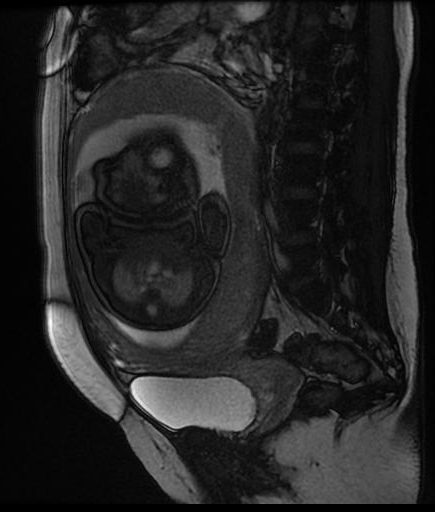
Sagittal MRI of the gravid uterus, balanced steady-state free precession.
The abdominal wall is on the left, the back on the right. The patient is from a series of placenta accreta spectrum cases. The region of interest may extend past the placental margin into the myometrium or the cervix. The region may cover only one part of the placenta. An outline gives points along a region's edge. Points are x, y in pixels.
Placenta accreta region of interest: outline 161,61 215,81 252,111 257,125 268,289 247,348 250,356 288,363 289,381 273,391 250,388 233,375 168,373 174,351 211,303 231,237 222,153 207,124 181,113 113,120 81,145 66,183 69,132 84,102 111,74.
The region is at most about 15% as thick as it is long. It fills about 10% of the picture.